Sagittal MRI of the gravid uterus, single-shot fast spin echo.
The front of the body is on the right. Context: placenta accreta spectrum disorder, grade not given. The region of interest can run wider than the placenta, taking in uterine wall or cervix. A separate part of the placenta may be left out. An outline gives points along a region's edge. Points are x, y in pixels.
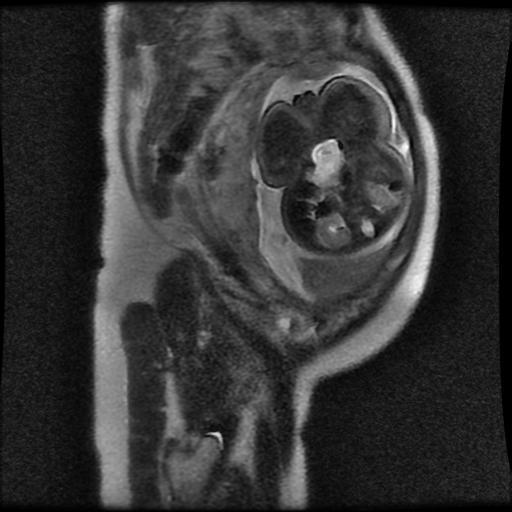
Placental region of interest: outline 284,50 252,65 215,108 199,140 196,180 228,248 252,250 257,239 252,129 269,82 284,70.
Measurements: The region takes up about 3% of the picture's area.